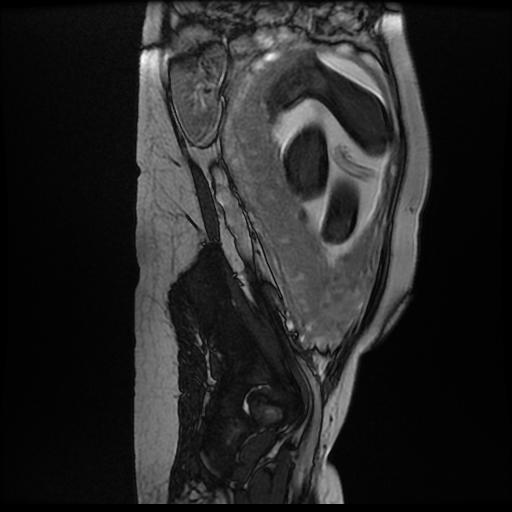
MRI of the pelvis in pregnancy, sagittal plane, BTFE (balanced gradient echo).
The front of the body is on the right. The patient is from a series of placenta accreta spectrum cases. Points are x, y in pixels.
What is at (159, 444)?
Subcutaneous fat.
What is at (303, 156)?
Fetal limb.
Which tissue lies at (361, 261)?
Placenta.
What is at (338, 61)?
Amniotic fluid.
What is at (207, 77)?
Maternal kidney.